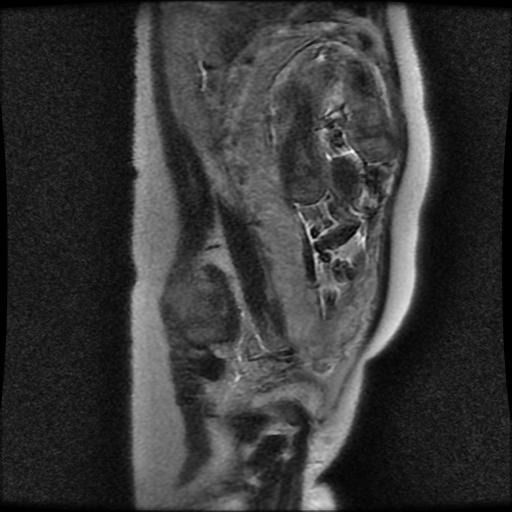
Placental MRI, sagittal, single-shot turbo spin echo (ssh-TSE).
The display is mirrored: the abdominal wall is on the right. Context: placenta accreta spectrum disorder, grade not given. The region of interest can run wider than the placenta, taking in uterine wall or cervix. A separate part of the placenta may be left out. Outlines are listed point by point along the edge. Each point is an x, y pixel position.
Position of the region of interest for placenta accreta: outline 276,23 245,48 229,69 225,100 228,166 272,292 279,332 292,357 309,360 348,345 368,316 379,278 381,208 372,225 366,269 334,320 324,323 295,213 275,169 267,118 271,78 298,48 326,32.
From top to bottom the region covers roughly 65% of the picture.